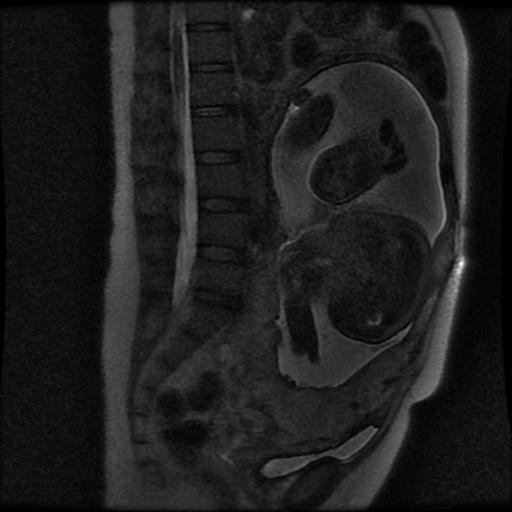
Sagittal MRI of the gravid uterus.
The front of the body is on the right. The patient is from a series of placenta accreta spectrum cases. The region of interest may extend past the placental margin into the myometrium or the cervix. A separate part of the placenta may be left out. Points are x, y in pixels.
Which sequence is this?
Single-shot turbo spin echo (ssh-TSE).
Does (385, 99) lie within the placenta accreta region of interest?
No, it lies outside the region.
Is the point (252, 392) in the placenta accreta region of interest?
Yes.
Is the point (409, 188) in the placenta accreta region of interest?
No, it lies outside the region.